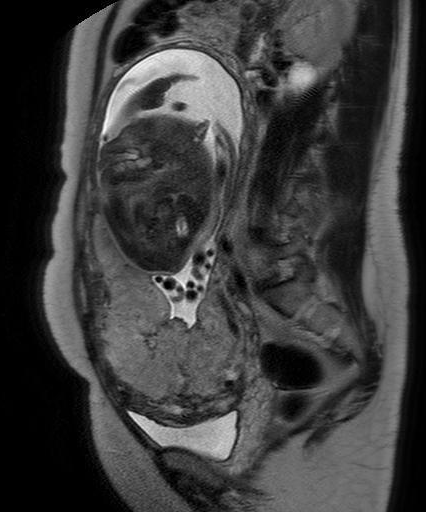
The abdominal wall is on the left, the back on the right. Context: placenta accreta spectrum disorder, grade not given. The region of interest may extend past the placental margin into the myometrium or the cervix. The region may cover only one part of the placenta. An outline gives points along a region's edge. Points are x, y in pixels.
Placental MRI, sagittal, single-shot turbo spin echo.
From top to bottom the placenta accreta region of interest covers roughly 40% of the picture. It takes up about 10% of the picture's area.
Placenta accreta region of interest: outline (90, 212) (122, 262) (150, 277) (169, 318) (184, 324) (199, 320) (206, 276) (221, 245) (244, 286) (258, 341) (258, 378) (232, 408) (179, 426) (125, 406) (102, 361) (81, 263).